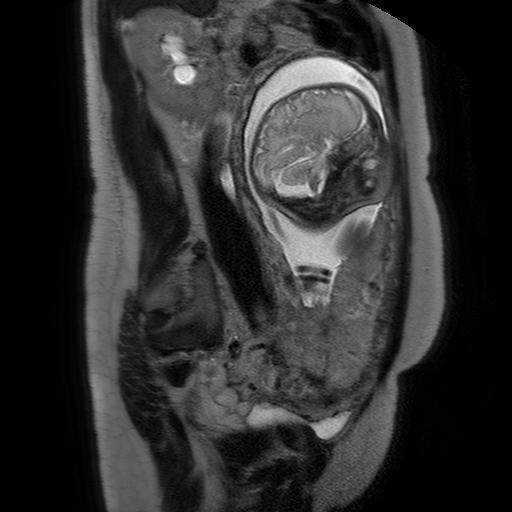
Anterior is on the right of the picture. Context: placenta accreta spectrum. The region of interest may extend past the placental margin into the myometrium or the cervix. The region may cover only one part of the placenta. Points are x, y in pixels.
Placental MRI, sagittal.
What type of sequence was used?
Single-shot fast spin echo.
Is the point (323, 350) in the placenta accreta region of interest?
Yes, it lies within the region.
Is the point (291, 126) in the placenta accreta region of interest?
No, it lies outside the region.
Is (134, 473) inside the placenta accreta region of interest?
No, it is outside.